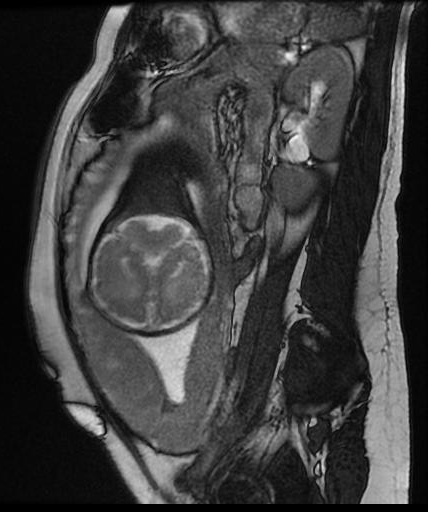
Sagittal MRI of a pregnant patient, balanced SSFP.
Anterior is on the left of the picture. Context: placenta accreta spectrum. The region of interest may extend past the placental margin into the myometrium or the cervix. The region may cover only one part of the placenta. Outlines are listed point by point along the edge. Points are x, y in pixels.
{"placenta accreta region of interest": "outline 80,289 96,315 140,346 166,397 178,405 188,398 185,374 204,314 232,289 223,392 199,450 157,451 121,418 75,347 70,306"}
From top to bottom the region covers roughly 30% of the picture.